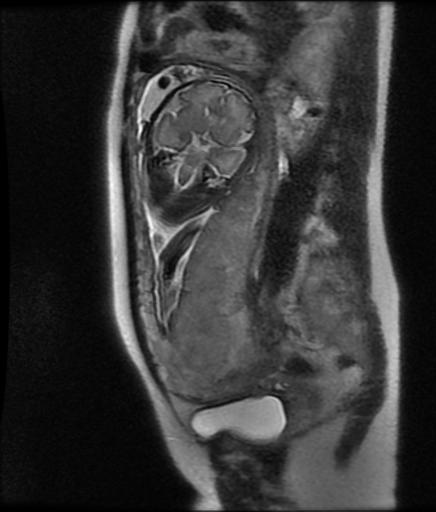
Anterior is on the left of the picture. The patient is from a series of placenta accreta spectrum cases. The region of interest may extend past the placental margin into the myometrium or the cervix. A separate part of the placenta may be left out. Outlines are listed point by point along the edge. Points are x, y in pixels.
MRI of the pelvis in pregnancy, sagittal plane, two sequences at about the same level.
Image 1, single-shot TSE: region of interest for placenta accreta, outline 266,173 252,293 280,325 280,356 269,378 251,391 228,400 188,399 159,376 187,260 215,212.
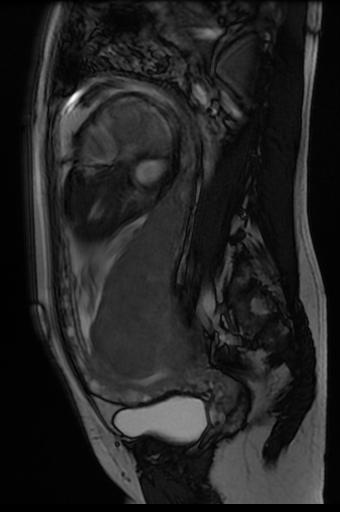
Image 2, balanced steady-state free precession: region of interest, outline 184,185 190,193 184,243 170,292 202,352 188,382 171,393 138,404 99,398 89,392 97,354 92,334 107,277 155,207.